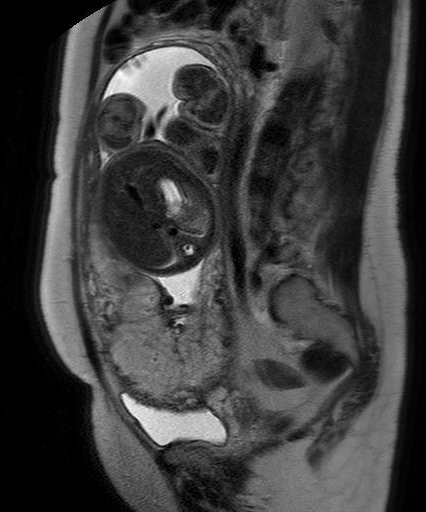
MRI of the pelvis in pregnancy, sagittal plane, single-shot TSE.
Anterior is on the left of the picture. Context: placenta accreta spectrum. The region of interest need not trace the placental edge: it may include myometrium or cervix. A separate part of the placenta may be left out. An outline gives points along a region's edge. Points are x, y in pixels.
Position of the placenta accreta region of interest: outline 88,189 105,241 121,263 157,288 173,329 185,326 192,315 202,275 222,236 234,306 234,347 225,385 215,404 186,413 151,408 126,394 106,362 94,336 88,301 83,246.
- The region spans about 45% of the picture's height.
- It takes up about 8% of the picture's area.